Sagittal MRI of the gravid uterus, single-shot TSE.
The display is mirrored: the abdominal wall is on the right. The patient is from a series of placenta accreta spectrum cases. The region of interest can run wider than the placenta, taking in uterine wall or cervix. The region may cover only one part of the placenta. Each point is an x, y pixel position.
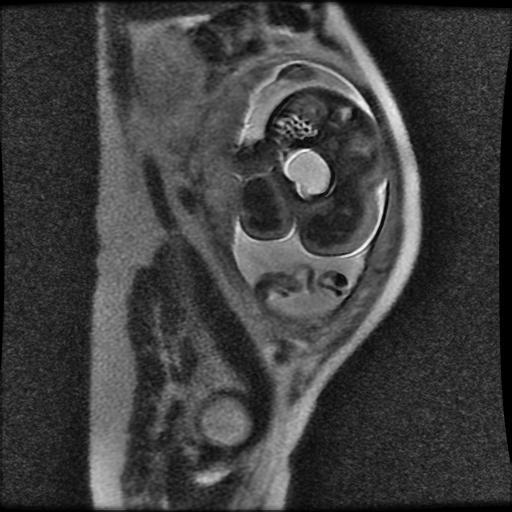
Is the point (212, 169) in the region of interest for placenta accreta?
Yes, it lies within the region.
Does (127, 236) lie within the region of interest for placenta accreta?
No, it lies outside the region.
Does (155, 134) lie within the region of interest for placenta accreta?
No, it is outside.